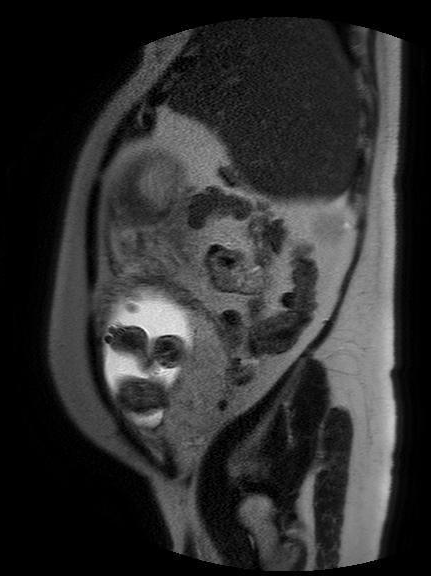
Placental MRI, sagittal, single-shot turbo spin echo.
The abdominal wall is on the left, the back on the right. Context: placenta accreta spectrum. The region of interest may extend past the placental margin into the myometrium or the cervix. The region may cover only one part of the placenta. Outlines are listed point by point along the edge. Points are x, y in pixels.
Position of the region of interest for placenta accreta: outline (195, 304) (212, 319) (225, 352) (222, 394) (207, 435) (183, 445) (147, 434) (140, 426) (160, 425) (185, 370) (188, 311).
The region fills about 2% of the picture.